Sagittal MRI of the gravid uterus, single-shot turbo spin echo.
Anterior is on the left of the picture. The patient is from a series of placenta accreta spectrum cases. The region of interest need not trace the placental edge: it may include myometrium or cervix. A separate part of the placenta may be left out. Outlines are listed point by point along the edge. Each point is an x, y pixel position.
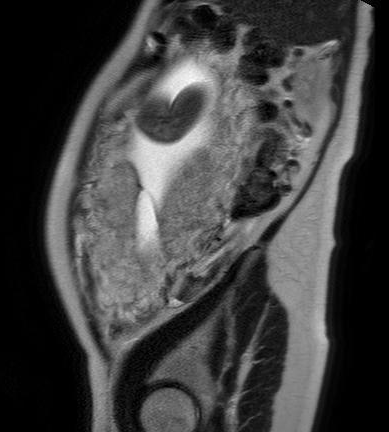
From top to bottom the placental region of interest covers roughly 45% of the picture. It takes up about 11% of the picture's area.
Placental region of interest: outline (203, 150) (234, 152) (248, 160) (223, 224) (188, 266) (175, 271) (148, 321) (111, 337) (77, 285) (75, 204) (89, 165) (132, 165) (139, 181) (132, 239) (149, 272) (159, 268) (165, 253) (158, 227) (171, 180).